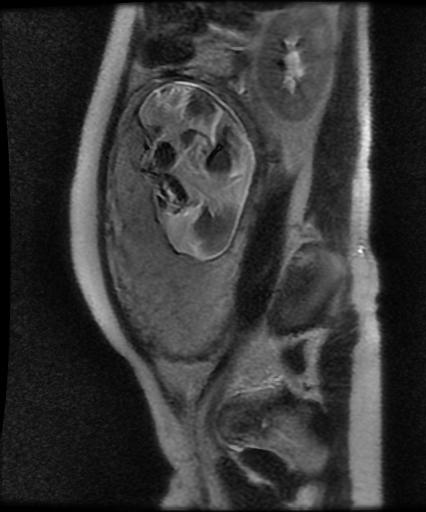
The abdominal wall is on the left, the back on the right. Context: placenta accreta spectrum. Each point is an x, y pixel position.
Sagittal MRI of a pregnant patient, single-shot turbo spin echo.
Fetal limb: (180, 228).
Placenta: (153, 258).
Iliopsoas muscle: (262, 265).
Gluteal muscle: (334, 365).
Femoral head: (285, 482).